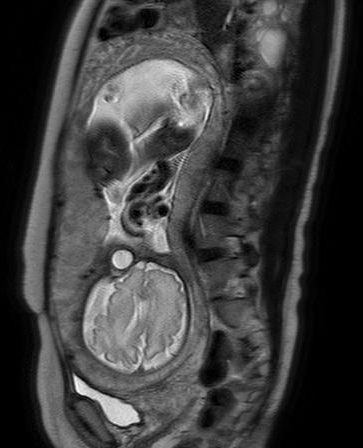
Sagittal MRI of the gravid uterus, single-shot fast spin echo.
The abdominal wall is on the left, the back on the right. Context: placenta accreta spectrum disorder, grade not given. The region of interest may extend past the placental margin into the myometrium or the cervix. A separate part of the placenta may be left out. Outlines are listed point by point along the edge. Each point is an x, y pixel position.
Measurements: The region of interest for placenta accreta fills about 10% of the picture.
Position of the region of interest for placenta accreta: outline 217,84 218,139 184,219 183,249 204,305 204,336 194,368 194,385 179,409 149,414 82,378 65,351 55,303 60,151 73,112 90,96 84,148 90,173 103,196 107,223 79,294 78,327 96,367 121,378 145,378 167,366 184,350 195,322 197,307 172,244 169,210 181,167 209,117.